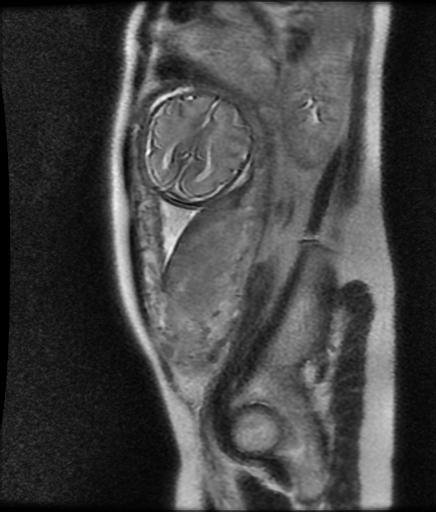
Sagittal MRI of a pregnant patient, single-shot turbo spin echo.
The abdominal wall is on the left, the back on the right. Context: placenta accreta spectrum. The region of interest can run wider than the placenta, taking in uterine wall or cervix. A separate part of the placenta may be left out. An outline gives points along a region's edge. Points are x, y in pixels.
- The region of interest for placenta accreta fills about 6% of the picture.
- From top to bottom the region covers roughly 40% of the picture.
Position of the region of interest for placenta accreta: outline 258,178 268,179 265,219 244,302 215,358 188,370 159,348 150,330 166,274 194,215.